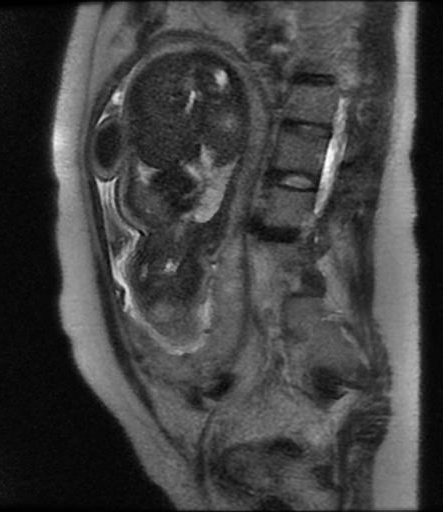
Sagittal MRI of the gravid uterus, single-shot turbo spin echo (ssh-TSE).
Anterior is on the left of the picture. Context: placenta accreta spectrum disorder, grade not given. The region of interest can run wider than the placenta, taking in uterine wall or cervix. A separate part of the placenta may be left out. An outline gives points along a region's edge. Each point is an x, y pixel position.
The placenta accreta region of interest takes up about 4% of the picture's area.
Position of the placenta accreta region of interest: outline 240,67 251,73 269,109 246,213 246,326 230,364 213,382 192,388 167,383 144,370 128,342 120,315 139,328 158,349 175,357 194,354 207,341 224,249 250,144 251,103.